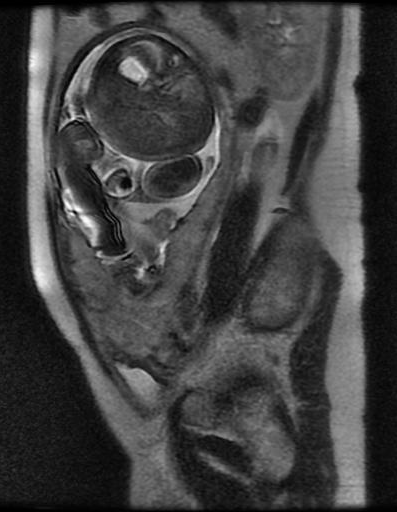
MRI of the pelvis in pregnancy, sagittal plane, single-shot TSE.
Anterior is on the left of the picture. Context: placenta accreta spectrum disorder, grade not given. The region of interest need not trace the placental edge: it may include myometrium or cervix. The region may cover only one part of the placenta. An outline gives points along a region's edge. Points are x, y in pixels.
Position of the placental region of interest: outline 226,158 234,165 193,278 192,301 200,317 200,357 186,376 175,379 119,360 99,348 78,305 60,252 60,211 73,232 91,241 122,286 139,294 156,293 166,277 171,238.
Measurements: The region spans about 45% of the picture's height.